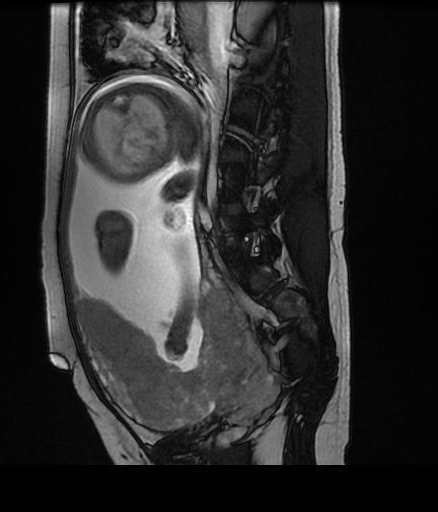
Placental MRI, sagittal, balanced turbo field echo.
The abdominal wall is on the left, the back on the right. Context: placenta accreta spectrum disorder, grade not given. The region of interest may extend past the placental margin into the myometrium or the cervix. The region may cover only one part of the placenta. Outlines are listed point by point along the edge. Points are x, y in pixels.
- The placenta accreta region of interest fills about 8% of the picture.
- It spans about 35% of the picture's height.
Position of the placenta accreta region of interest: outline 210,250 216,267 244,307 275,379 276,395 264,414 246,425 229,422 218,412 194,427 151,430 121,413 105,391 81,334 75,300 81,294 102,302 123,321 135,325 174,365 198,366 205,327 196,315 196,306.